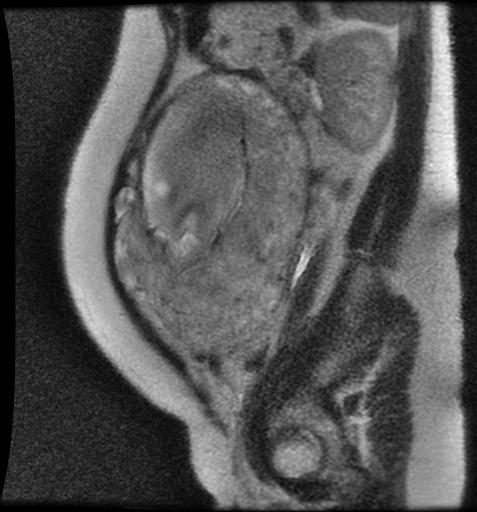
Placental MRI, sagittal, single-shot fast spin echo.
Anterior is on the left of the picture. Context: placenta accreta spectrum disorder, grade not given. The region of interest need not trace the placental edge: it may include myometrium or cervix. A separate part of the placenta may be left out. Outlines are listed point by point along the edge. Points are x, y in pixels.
Region of interest for placenta accreta: outline (217, 77) (277, 97) (296, 121) (310, 170) (288, 283) (272, 311) (239, 342) (203, 350) (144, 317) (113, 260) (111, 210) (121, 177) (142, 146) (142, 217) (171, 262) (198, 260) (216, 242) (244, 188) (241, 143) (229, 112) (205, 90) (205, 82).
The region spans about 55% of the picture's height. It fills about 11% of the picture.